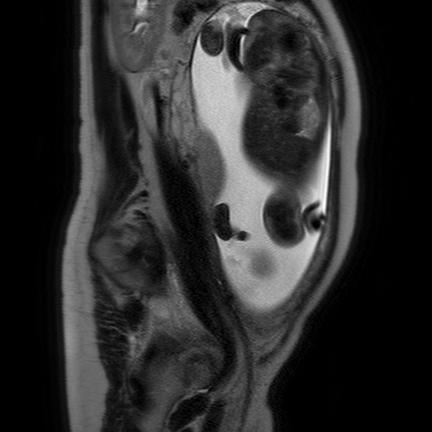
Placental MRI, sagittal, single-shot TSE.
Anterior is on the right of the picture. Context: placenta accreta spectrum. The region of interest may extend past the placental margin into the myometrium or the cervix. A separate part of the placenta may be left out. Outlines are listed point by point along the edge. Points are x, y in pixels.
The placental region of interest fills about 1% of the picture.
Placental region of interest: outline 175,122 180,149 191,181 208,212 220,191 222,176 211,135.